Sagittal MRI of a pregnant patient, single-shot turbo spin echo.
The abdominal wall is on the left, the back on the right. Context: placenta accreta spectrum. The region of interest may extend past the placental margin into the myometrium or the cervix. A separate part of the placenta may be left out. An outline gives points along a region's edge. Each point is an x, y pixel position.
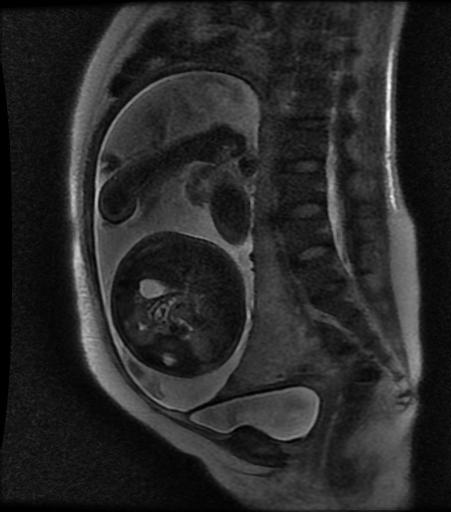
- The region of interest for placenta accreta is at most about 25% as thick as it is long.
- It takes up about 4% of the picture's area.
Region of interest for placenta accreta: outline 263,115 272,119 273,225 283,273 339,373 330,389 287,383 221,395 252,339 258,280 252,234.